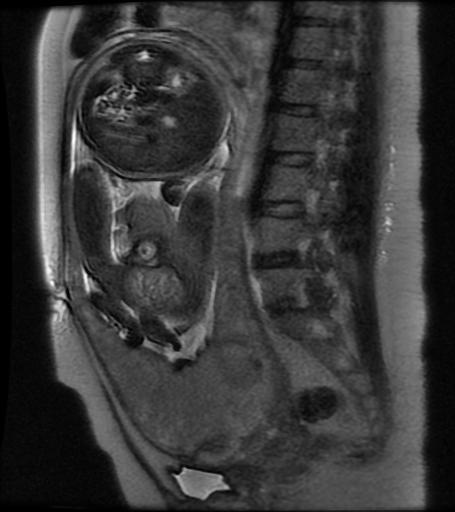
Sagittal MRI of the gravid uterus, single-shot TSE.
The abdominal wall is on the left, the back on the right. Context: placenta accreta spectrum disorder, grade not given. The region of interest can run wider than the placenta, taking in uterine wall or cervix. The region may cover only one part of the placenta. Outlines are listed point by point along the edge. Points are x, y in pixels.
The placenta accreta region of interest spans about 60% of the picture's height.
{"placenta accreta region of interest": "outline 234,170 243,280 301,433 294,458 267,473 179,459 151,441 122,403 75,315 82,301 119,341 173,364 194,361 213,337 219,219 225,181"}